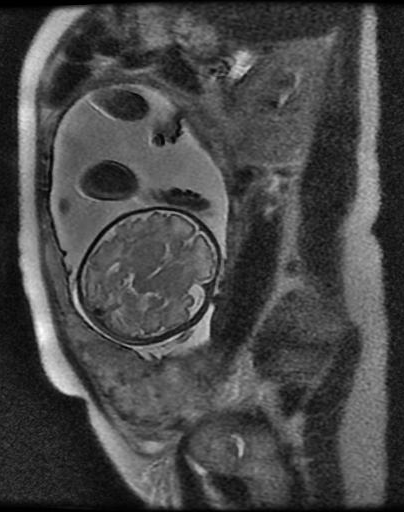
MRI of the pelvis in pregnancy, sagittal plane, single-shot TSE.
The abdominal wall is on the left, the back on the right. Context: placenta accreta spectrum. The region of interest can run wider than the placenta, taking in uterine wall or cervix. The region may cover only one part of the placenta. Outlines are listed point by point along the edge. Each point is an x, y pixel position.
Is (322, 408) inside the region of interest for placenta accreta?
No, it is outside.
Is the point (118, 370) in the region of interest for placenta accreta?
Yes.
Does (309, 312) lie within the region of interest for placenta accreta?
No, it is outside.
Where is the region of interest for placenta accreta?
Region of interest for placenta accreta: outline (48, 231) (74, 313) (94, 331) (130, 346) (158, 365) (192, 354) (208, 340) (214, 345) (218, 350) (216, 396) (206, 411) (166, 435) (135, 430) (106, 403) (73, 350) (46, 258).